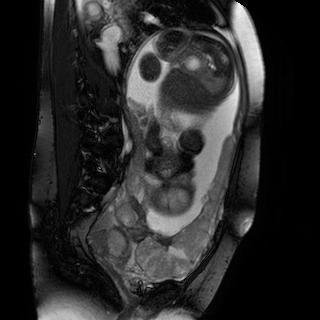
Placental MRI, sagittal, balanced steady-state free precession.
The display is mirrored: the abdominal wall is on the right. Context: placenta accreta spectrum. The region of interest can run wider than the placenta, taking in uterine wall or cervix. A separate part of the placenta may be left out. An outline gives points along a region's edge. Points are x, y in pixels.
The placental region of interest fills about 9% of the picture. From top to bottom the region covers roughly 55% of the picture.
Placental region of interest: outline (127, 108) (134, 147) (113, 198) (88, 238) (100, 257) (120, 274) (150, 280) (182, 277) (206, 254) (221, 217) (233, 136) (224, 142) (199, 213) (190, 225) (163, 239) (149, 229) (143, 214) (143, 147) (135, 118).